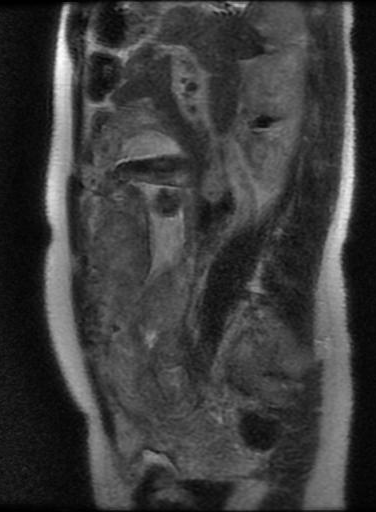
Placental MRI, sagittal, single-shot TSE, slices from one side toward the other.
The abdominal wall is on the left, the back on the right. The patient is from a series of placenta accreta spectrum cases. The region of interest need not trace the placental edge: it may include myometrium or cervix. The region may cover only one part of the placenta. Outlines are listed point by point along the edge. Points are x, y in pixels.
Image 1: placental region of interest, outline 88,171 129,191 142,212 145,237 141,268 126,301 116,343 131,396 153,419 166,423 187,421 226,405 215,431 187,449 164,450 148,441 121,405 96,356 84,311 81,178.
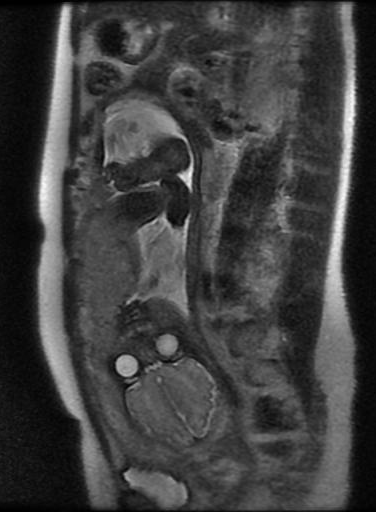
Image 2: region of interest, outline 92,178 98,207 126,245 131,263 131,274 113,303 105,353 129,426 147,445 172,453 220,449 236,434 251,462 251,475 241,486 226,491 199,481 138,471 113,439 79,350 70,286 72,230 78,204.
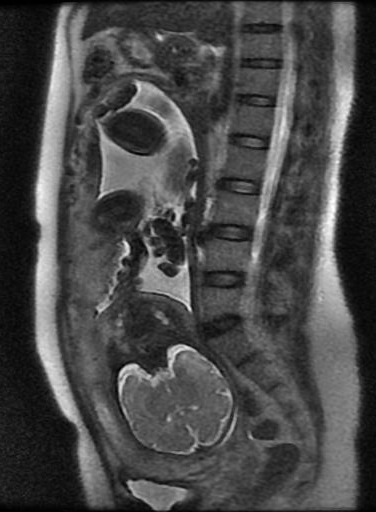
Image 3: region of interest, outline 85,120 95,130 97,150 97,178 89,204 91,222 109,238 112,247 111,271 95,312 94,357 99,380 119,431 131,448 157,459 195,465 216,460 238,441 220,474 206,480 152,481 116,460 77,369 67,306 68,178 72,143 79,121.
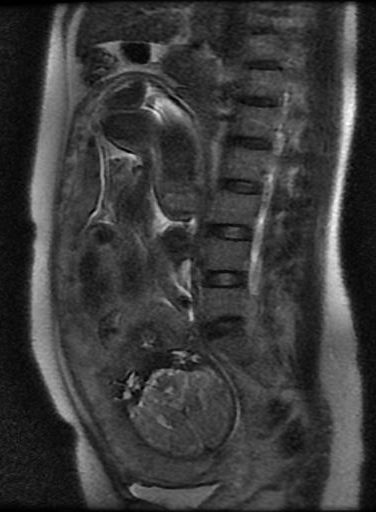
Image 4: region of interest, outline 91,137 99,160 99,170 95,194 85,220 75,234 68,288 71,325 84,337 96,359 101,386 110,407 150,459 172,464 197,465 221,461 239,453 224,465 207,470 183,483 141,476 120,460 91,418 67,368 61,335 55,263 65,178 64,161 80,141.
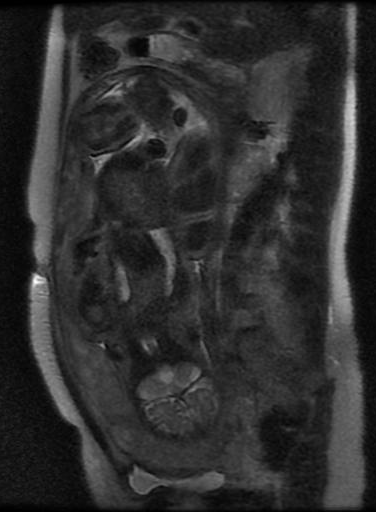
Image 5: region of interest, outline 74,152 86,158 91,175 85,209 71,235 68,261 71,297 83,342 106,366 126,413 151,444 182,451 233,435 212,469 181,476 145,466 123,449 104,425 61,335 55,245 62,178.
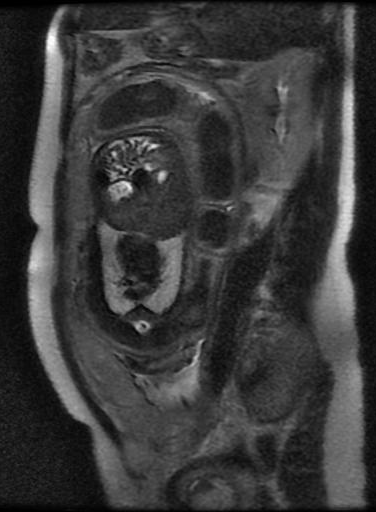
Image 6: region of interest, outline 88,102 81,137 84,219 78,234 76,292 98,346 146,405 168,415 201,411 191,437 177,450 158,451 136,442 104,412 81,374 70,337 66,179 79,114.
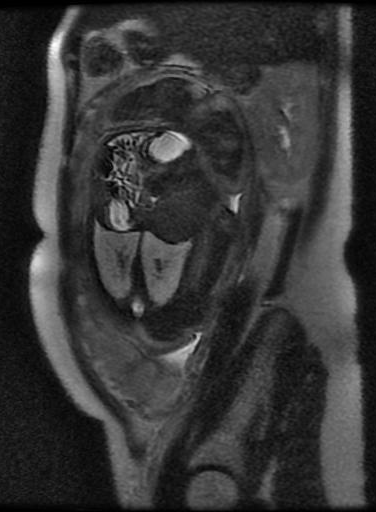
Image 7: region of interest, outline 93,147 84,174 82,209 92,298 123,346 154,372 177,377 199,375 188,396 171,411 140,414 100,379 83,343 72,296 69,204 79,164.
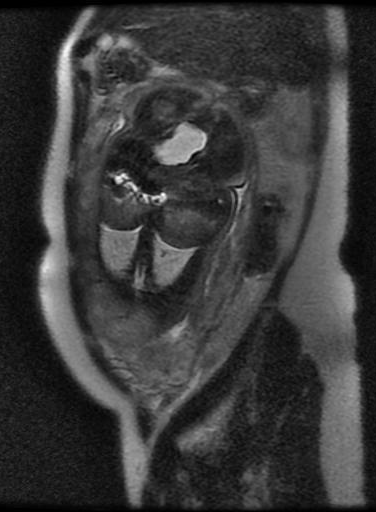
Image 8: region of interest, outline 229,277 234,278 222,308 203,339 199,354 184,379 164,386 124,376 101,340 133,347 160,349 176,337 198,313 211,290.
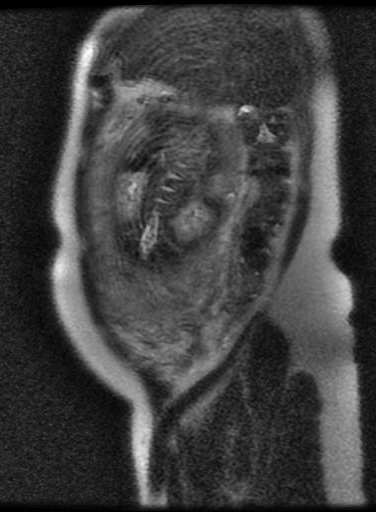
Image 9: region of interest, outline 111,137 114,247 131,274 162,277 210,246 234,244 210,324 183,364 160,365 111,328 99,294 84,204 93,167.